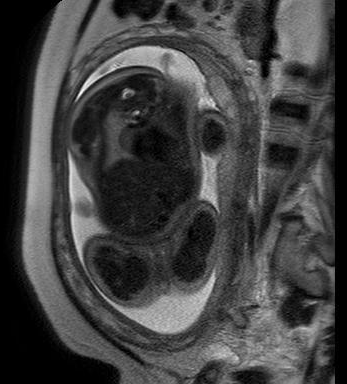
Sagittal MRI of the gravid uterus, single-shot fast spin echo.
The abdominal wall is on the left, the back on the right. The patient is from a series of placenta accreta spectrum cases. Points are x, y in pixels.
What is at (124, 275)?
Fetal limb.
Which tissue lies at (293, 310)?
Rectum or sigmoid colon.
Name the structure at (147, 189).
Fetal trunk.
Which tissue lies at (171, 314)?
Amniotic fluid.
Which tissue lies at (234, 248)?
Placenta.